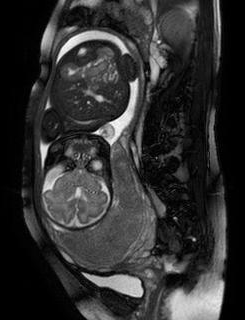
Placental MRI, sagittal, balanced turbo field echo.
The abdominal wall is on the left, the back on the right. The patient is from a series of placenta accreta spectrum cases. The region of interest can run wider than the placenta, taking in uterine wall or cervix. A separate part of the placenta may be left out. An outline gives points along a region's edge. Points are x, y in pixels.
The placenta accreta region of interest spans about 45% of the picture's height. It fills about 10% of the picture.
{"placenta accreta region of interest": "outline 126,135 133,166 154,210 155,237 150,252 163,262 156,285 134,274 96,275 80,268 65,260 45,231 43,215 61,232 91,230 104,220 116,199 111,145"}